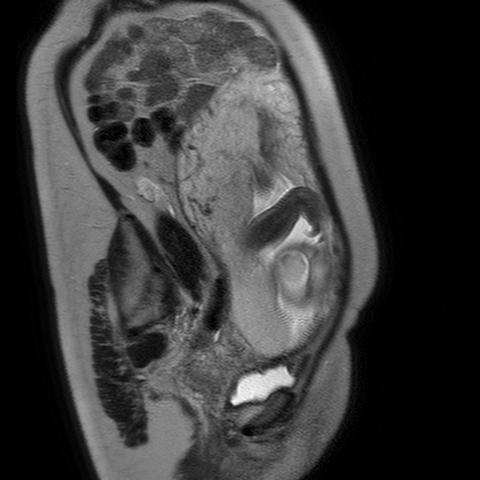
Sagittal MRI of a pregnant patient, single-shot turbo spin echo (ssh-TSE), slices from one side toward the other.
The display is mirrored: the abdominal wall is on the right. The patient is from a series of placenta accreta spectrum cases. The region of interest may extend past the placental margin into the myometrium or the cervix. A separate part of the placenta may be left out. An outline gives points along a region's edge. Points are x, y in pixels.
Image 1: placenta accreta region of interest, outline 230,82 201,105 185,134 176,162 177,193 187,221 223,265 237,340 266,356 286,343 288,324 279,317 275,284 236,242 249,211 256,118 246,92.
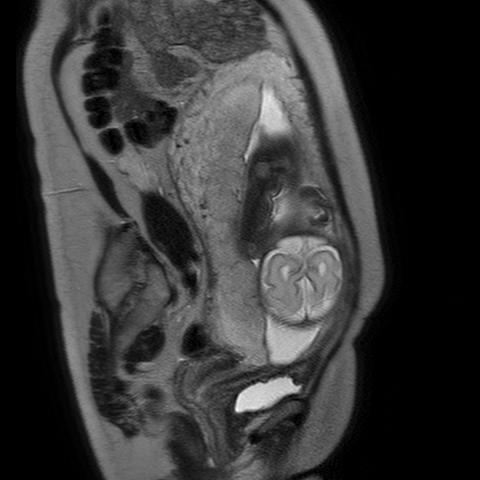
Image 2: region of interest, outline 247,55 203,81 181,109 167,155 174,185 204,244 207,327 223,352 192,355 181,365 175,384 182,405 198,409 274,372 267,365 254,266 233,246 241,151 260,91 260,66.
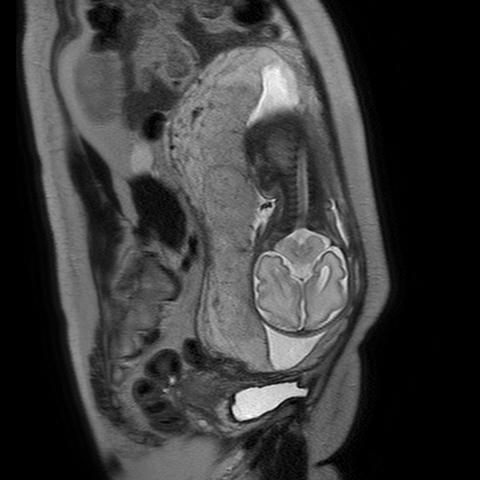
Image 3: region of interest, outline 257,45 228,50 213,61 185,90 164,129 167,162 198,217 206,246 198,309 203,350 210,362 234,360 254,374 279,371 269,364 265,330 249,295 249,227 256,200 238,138 267,61 268,47.
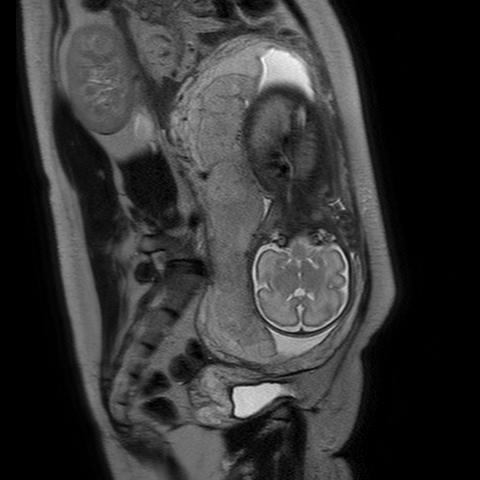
Image 4: region of interest, outline 246,34 204,55 177,96 168,134 207,235 208,286 196,326 225,363 274,376 285,372 268,329 248,304 242,271 261,214 261,198 240,155 241,124 260,73.
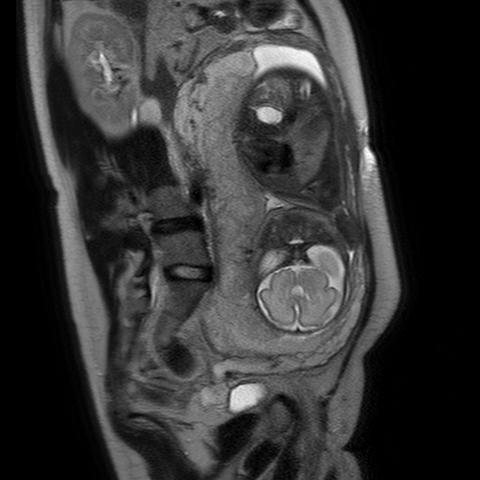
Image 5: region of interest, outline 232,36 179,86 171,122 210,180 209,221 217,254 204,333 229,373 255,376 308,363 286,350 250,305 246,244 262,197 239,167 230,131 253,68 251,51.
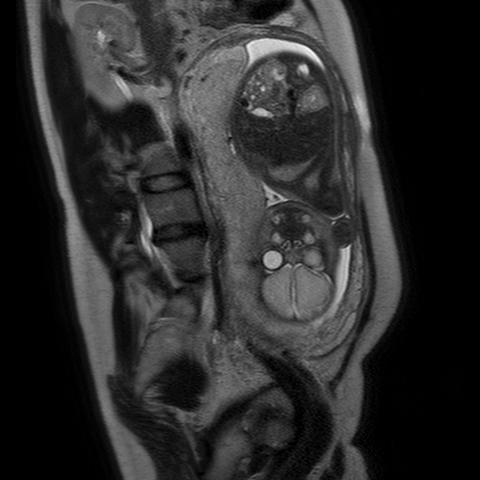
Image 6: region of interest, outline 232,34 203,51 187,68 179,88 181,114 197,142 221,241 222,287 237,328 255,347 308,355 307,329 279,325 266,315 253,294 250,235 263,211 261,191 234,160 222,131 226,107 244,66 243,47.
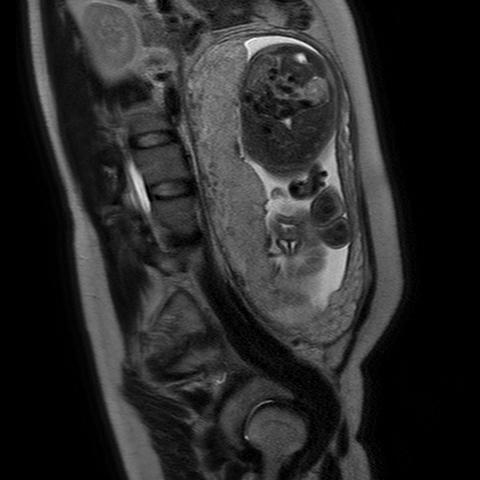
Image 7: region of interest, outline 227,34 197,59 186,87 186,110 203,200 220,248 253,308 282,335 318,344 315,310 307,306 294,311 281,305 270,291 263,234 265,191 256,173 238,157 233,142 236,89 245,68 245,52 241,42.
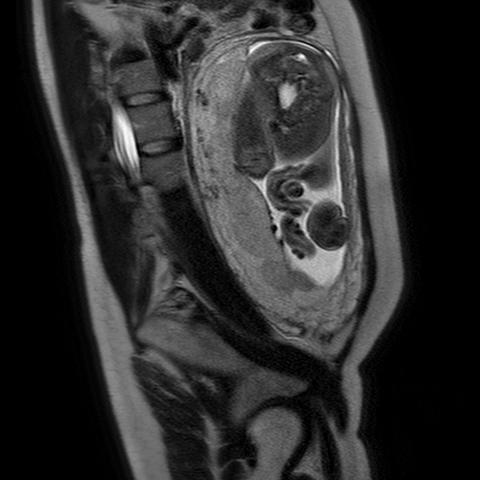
Image 8: region of interest, outline 250,31 225,38 205,55 192,79 186,102 190,161 219,248 248,298 276,330 291,338 317,338 331,334 332,300 285,268 261,193 228,154 228,125.
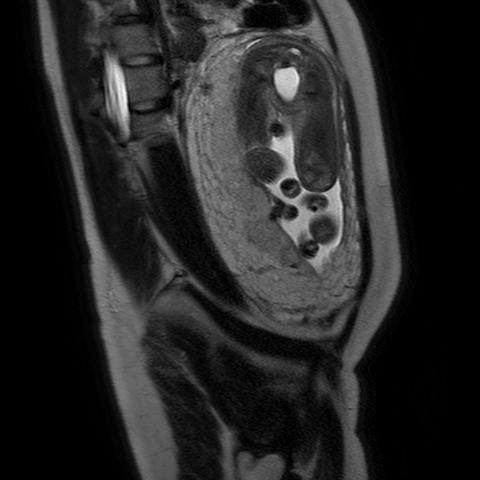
Image 9: region of interest, outline 236,35 215,40 198,64 188,97 186,132 202,211 240,292 259,311 283,323 323,319 328,307 317,280 272,221 265,192 238,165.
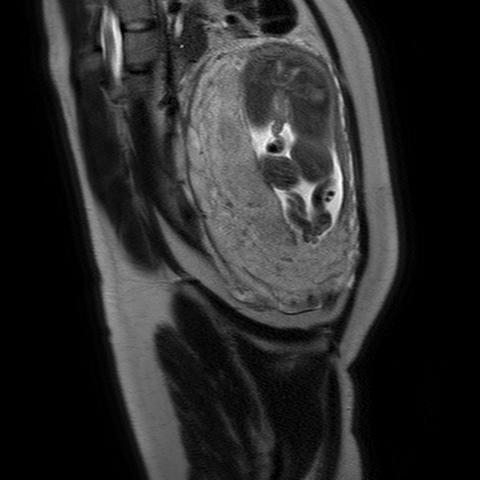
Image 10: region of interest, outline 235,49 206,62 196,77 185,134 193,197 237,299 280,312 314,310 350,276 350,265 314,258 292,240 241,117.